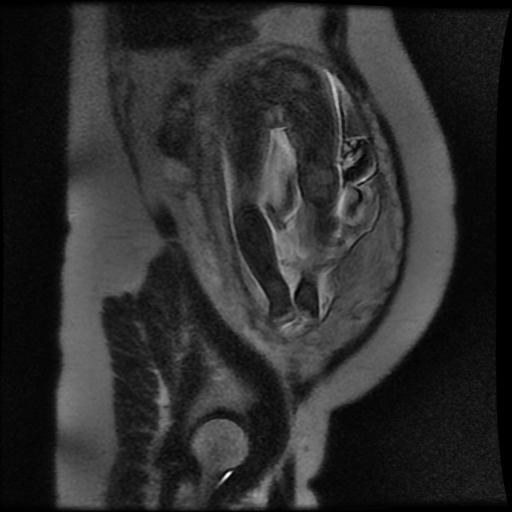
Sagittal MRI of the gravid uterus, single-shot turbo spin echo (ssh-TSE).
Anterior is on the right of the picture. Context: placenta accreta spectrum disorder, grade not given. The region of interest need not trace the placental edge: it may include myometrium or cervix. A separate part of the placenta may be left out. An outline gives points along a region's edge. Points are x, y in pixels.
Measurements: From top to bottom the placenta accreta region of interest covers roughly 45% of the picture. It takes up about 4% of the picture's area.
Position of the placenta accreta region of interest: outline (201, 142) (201, 169) (224, 262) (227, 316) (292, 374) (305, 373) (349, 340) (382, 306) (402, 234) (395, 200) (383, 202) (364, 237) (335, 268) (335, 298) (328, 315) (285, 339) (256, 312) (234, 266) (213, 169).